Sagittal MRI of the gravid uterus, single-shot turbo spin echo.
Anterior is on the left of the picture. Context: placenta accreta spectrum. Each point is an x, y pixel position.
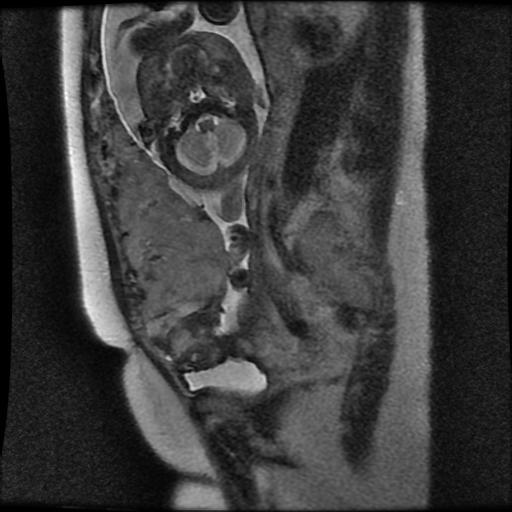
Paraspinal muscle: (380, 70).
Iliopsoas muscle: (325, 100).
Placenta: (198, 277).
Rectum or sigmoid colon: (308, 364).
Subcutaneous fat: (402, 402) and (392, 472).
Pubic bone: (229, 444).